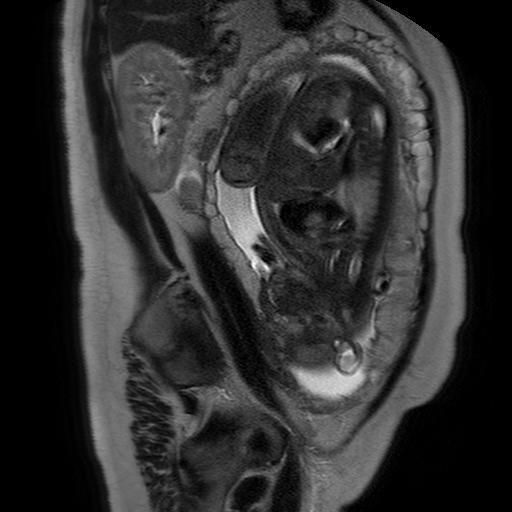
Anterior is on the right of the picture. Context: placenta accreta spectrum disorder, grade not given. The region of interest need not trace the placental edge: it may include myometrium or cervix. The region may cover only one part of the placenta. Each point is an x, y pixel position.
MRI of the pelvis in pregnancy, sagittal plane, single-shot TSE.
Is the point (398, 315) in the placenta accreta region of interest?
Yes, it is inside.
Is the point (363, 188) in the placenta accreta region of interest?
No, it is outside.